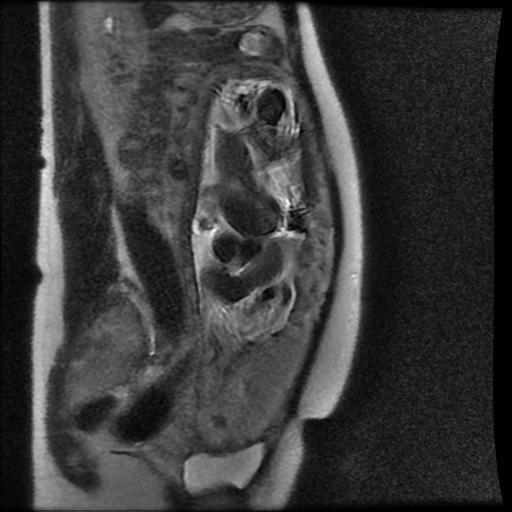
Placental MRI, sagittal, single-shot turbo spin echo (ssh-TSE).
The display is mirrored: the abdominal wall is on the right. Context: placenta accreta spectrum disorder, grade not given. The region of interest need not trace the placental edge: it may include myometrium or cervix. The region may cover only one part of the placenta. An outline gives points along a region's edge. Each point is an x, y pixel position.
The placenta accreta region of interest is at most about 35% as thick as it is long.
{"placenta accreta region of interest": "outline (320, 241) (301, 250) (297, 308) (287, 325) (242, 346) (226, 370) (205, 324) (174, 416) (177, 442) (192, 454) (242, 448) (264, 437) (290, 397) (332, 282) (335, 252)"}